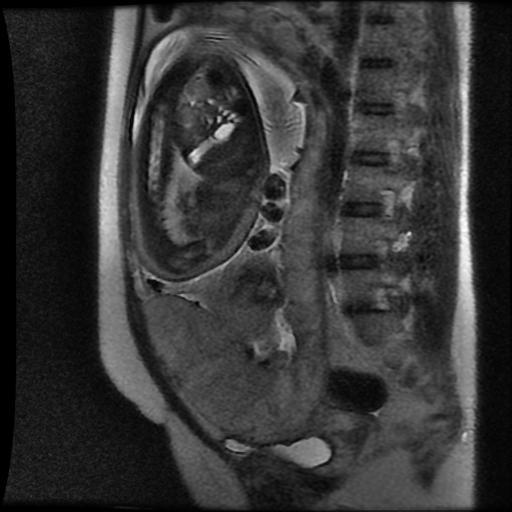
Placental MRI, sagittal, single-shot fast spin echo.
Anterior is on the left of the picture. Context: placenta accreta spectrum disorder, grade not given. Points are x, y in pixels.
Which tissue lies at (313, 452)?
Maternal bladder.
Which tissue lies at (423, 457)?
Gluteal muscle.
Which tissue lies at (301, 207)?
Myometrium.
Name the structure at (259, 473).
Pubic bone.
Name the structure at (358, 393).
Rectum or sigmoid colon.